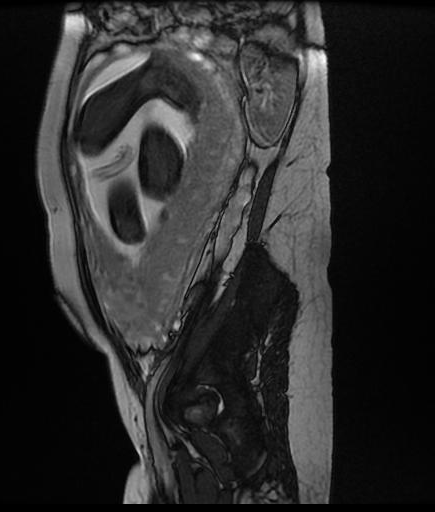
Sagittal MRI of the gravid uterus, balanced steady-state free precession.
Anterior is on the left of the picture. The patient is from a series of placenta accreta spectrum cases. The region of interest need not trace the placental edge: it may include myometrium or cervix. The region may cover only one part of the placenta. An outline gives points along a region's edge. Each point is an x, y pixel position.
Position of the placental region of interest: outline 171,47 191,47 213,59 228,75 243,115 245,147 193,273 175,334 162,349 153,345 140,352 138,348 136,355 108,318 95,286 83,242 81,213 105,243 137,270 186,177 205,104 201,86 173,56.
- The region is at most about 25% as thick as it is long.